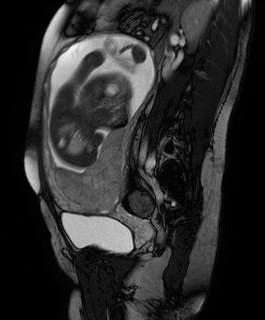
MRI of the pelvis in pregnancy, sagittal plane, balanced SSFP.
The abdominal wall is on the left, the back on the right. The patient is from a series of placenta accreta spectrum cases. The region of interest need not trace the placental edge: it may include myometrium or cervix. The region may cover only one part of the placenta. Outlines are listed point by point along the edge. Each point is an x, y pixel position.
Placental region of interest: outline 132,124 122,203 128,213 148,220 144,226 127,227 112,216 82,214 62,207 45,171 45,149 56,167 83,173 98,159 108,135.
- The region spans about 30% of the picture's height.
- At its thickest the region measures about 40% of its long extent.